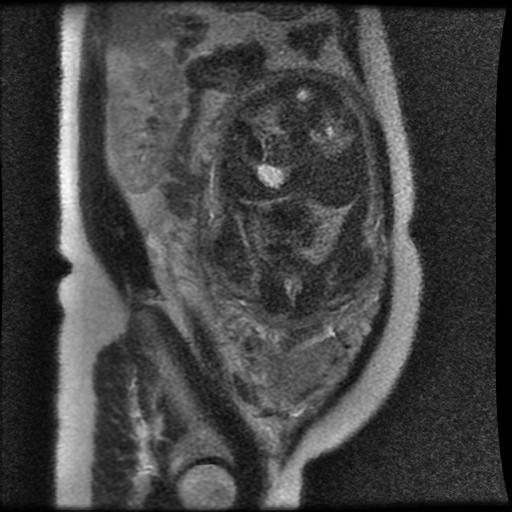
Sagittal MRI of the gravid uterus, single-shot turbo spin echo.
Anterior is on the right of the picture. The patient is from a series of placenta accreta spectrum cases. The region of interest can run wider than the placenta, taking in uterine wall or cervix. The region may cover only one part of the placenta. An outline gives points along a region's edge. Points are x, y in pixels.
The placenta accreta region of interest takes up about 3% of the picture's area.
Position of the placenta accreta region of interest: outline (382, 266) (332, 331) (291, 349) (212, 294) (212, 309) (235, 344) (253, 388) (270, 405) (301, 408) (324, 395) (360, 348).